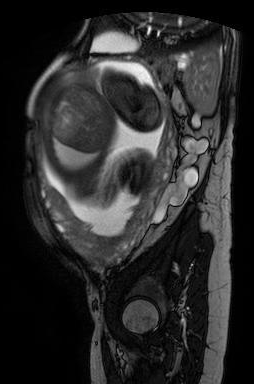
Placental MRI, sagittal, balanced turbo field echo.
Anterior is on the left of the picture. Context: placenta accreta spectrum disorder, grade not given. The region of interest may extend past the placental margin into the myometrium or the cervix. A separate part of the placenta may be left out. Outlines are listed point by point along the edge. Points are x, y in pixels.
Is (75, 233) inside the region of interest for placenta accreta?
Yes, it lies within the region.
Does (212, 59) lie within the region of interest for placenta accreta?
No, it lies outside the region.
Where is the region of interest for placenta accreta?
Region of interest for placenta accreta: outline 167,140 171,159 169,175 146,229 119,264 98,270 78,255 57,231 50,212 51,188 93,235 121,237 151,181 157,153.